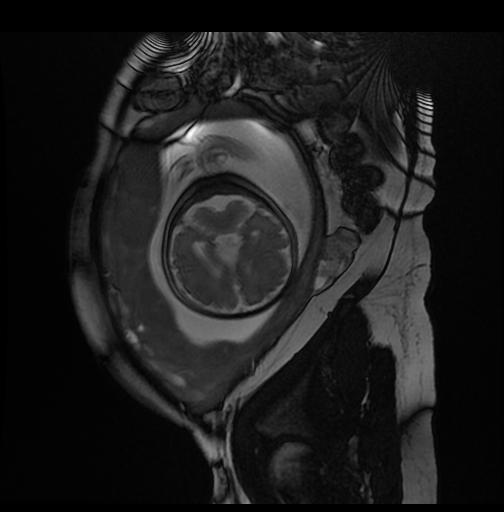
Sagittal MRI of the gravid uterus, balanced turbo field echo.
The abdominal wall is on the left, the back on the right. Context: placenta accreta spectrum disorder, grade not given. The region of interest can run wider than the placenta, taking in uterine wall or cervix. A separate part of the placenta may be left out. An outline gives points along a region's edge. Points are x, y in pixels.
Position of the placental region of interest: outline 126,148 159,148 161,208 149,264 175,321 205,343 240,339 206,409 178,403 134,356 105,292 93,229 108,173.
The region spans about 50% of the picture's height.